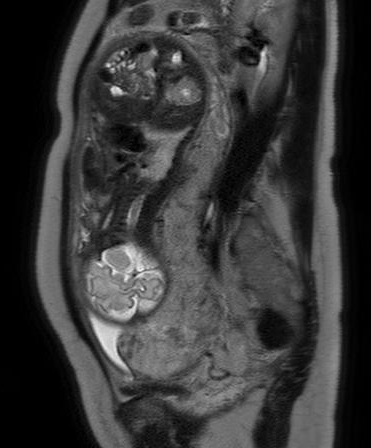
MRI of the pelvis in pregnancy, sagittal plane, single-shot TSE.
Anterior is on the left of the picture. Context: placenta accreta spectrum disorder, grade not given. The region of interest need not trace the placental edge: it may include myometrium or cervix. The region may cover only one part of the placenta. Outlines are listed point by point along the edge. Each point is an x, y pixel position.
- At its thickest the placental region of interest measures about 20% of its long extent.
Placental region of interest: outline (215, 77) (231, 122) (226, 151) (208, 180) (200, 229) (220, 328) (199, 365) (176, 381) (153, 381) (122, 358) (119, 343) (128, 329) (159, 314) (171, 293) (160, 221) (205, 121).